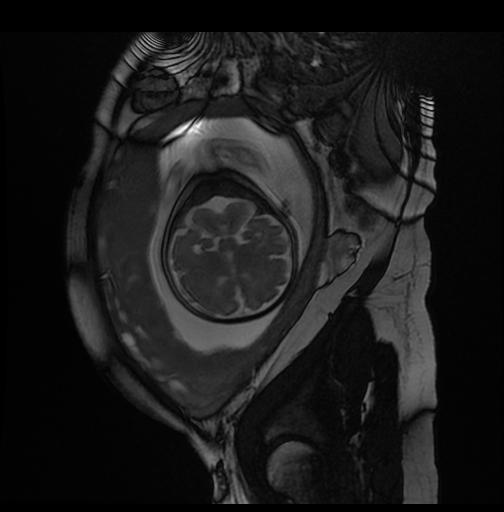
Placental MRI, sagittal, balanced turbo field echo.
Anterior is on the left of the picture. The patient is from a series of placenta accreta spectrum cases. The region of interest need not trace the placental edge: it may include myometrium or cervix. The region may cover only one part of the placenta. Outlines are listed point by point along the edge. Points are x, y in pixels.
Measurements: The placenta accreta region of interest fills about 6% of the picture.
Position of the placenta accreta region of interest: outline 142,147 156,151 147,261 170,332 201,354 260,350 215,410 190,413 122,341 96,272 97,218 108,175 123,148.